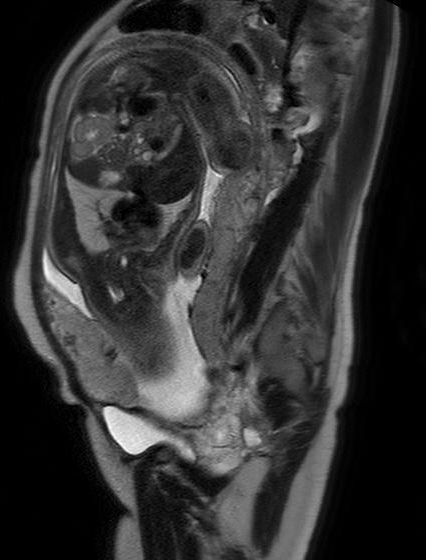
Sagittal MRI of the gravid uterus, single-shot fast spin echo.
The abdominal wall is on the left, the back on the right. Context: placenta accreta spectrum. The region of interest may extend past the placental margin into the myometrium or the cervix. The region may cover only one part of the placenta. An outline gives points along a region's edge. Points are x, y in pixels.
The placental region of interest spans about 50% of the picture's height.
Placental region of interest: outline (264, 170) (261, 199) (228, 284) (226, 338) (236, 371) (240, 446) (236, 454) (217, 457) (138, 409) (88, 395) (50, 331) (43, 277) (53, 295) (101, 331) (132, 383) (139, 408) (169, 423) (189, 424) (209, 410) (211, 361) (193, 325) (195, 304) (217, 243) (219, 194) (232, 179).